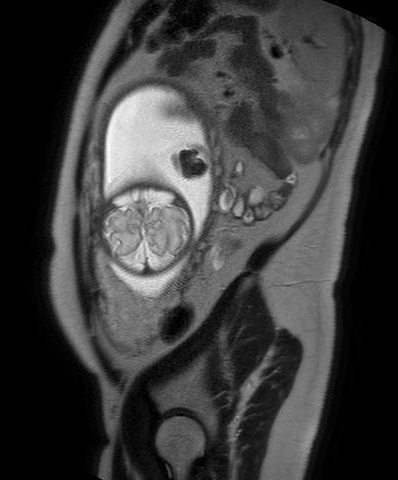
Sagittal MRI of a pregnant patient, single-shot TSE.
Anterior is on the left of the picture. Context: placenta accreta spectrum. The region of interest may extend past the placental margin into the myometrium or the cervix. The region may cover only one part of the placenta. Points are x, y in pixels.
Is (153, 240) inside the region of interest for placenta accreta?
No.
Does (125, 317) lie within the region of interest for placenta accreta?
Yes, it lies within the region.
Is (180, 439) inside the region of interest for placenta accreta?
No.